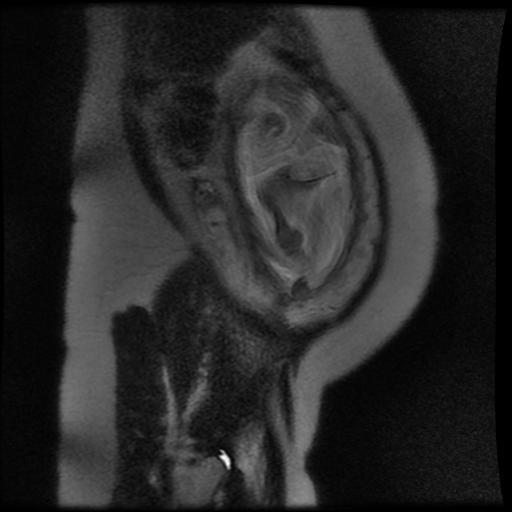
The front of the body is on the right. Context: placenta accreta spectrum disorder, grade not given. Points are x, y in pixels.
Placental MRI, sagittal, single-shot turbo spin echo.
Position of the maternal bowel: (198, 46) and (197, 100).
Position of the subcutaneous fat: (106, 66), (386, 126) and (402, 266).
Position of the iliopsoas muscle: (228, 317).
Position of the gluteal muscle: (139, 338).